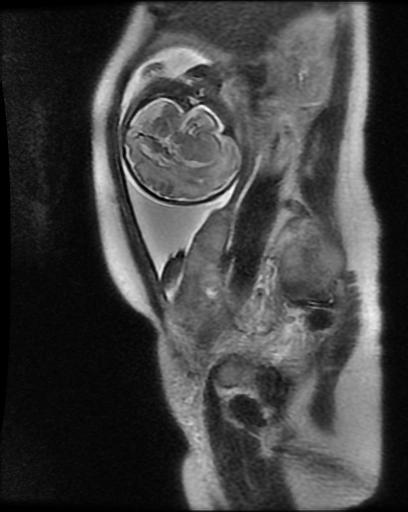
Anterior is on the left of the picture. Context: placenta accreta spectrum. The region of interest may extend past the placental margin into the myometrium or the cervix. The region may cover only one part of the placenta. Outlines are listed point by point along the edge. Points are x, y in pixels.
MRI of the pelvis in pregnancy, sagittal plane, single-shot turbo spin echo (ssh-TSE).
At its thickest the region of interest for placenta accreta measures about 30% of its long extent.
Region of interest for placenta accreta: outline (219, 211) (228, 211) (221, 251) (221, 291) (211, 319) (193, 334) (167, 316) (185, 283) (196, 237).